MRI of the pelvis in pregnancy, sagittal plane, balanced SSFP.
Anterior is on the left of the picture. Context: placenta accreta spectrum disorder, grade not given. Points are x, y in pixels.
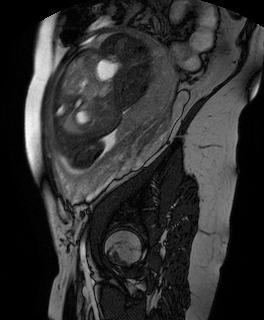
Position of the maternal bowel: (177, 32).
Position of the fetal trunk: (105, 70).
Position of the subcutaneous fat: (216, 114) and (205, 247).
Position of the fetal limb: (77, 147).
Position of the femoral head: (122, 246).